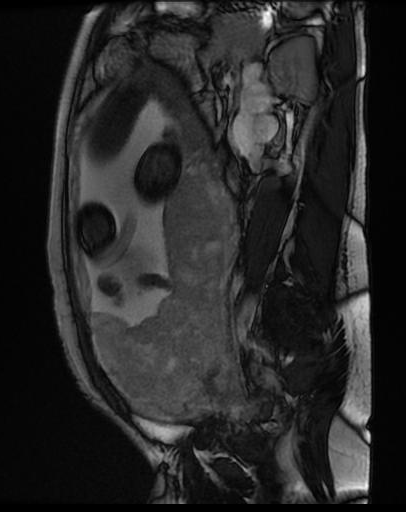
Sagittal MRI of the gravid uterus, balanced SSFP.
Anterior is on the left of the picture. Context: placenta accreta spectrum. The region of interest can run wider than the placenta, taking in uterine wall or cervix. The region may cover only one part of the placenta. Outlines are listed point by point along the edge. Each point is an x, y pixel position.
Position of the placenta accreta region of interest: outline (197, 128) (216, 150) (239, 217) (228, 291) (239, 399) (228, 416) (215, 411) (180, 425) (129, 409) (93, 351) (89, 321) (90, 307) (138, 326) (170, 296) (165, 207).
The region fills about 11% of the picture.